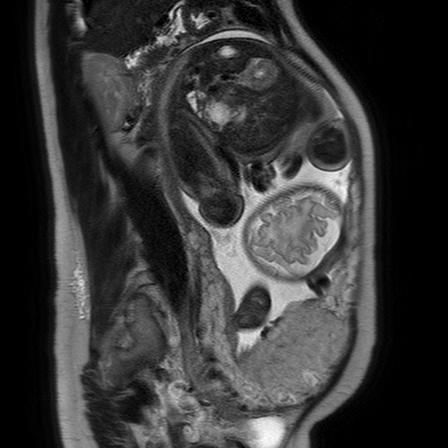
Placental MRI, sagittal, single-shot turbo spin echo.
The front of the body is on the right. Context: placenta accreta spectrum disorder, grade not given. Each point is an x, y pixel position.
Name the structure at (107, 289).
Paraspinal muscle.
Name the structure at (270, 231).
Fetal brain.
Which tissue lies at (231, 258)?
Amniotic fluid.
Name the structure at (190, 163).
Fetal limb.
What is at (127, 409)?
Gluteal muscle.